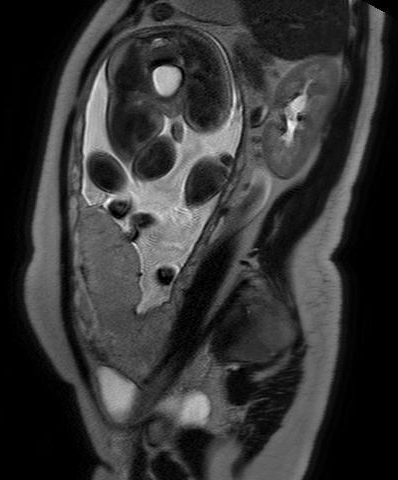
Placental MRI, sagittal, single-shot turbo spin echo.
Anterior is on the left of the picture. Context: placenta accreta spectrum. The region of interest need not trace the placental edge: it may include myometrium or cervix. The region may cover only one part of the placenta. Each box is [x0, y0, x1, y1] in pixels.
The placental region of interest spans about 35% of the picture's height.
Position of the placental region of interest: box [70, 206, 172, 376].